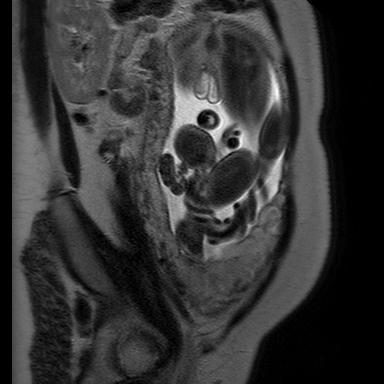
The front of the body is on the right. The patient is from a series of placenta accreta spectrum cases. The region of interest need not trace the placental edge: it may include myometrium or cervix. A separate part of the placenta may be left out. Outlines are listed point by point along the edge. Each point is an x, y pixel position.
MRI of the pelvis in pregnancy, sagittal plane, single-shot turbo spin echo (ssh-TSE).
The placenta accreta region of interest spans about 40% of the picture's height. It fills about 5% of the picture.
Position of the placenta accreta region of interest: outline 141,166 138,197 154,242 189,307 207,316 236,297 257,275 273,251 278,236 281,199 276,199 262,211 253,233 222,246 206,259 191,259 179,250 173,239 153,167.